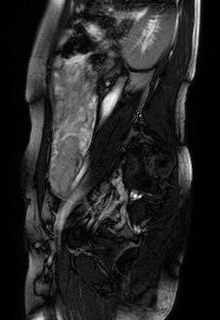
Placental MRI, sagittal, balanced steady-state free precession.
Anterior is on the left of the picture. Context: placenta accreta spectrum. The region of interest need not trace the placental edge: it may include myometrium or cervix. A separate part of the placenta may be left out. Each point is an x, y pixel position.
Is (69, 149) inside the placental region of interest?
Yes, it lies within the region.
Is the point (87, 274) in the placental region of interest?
No.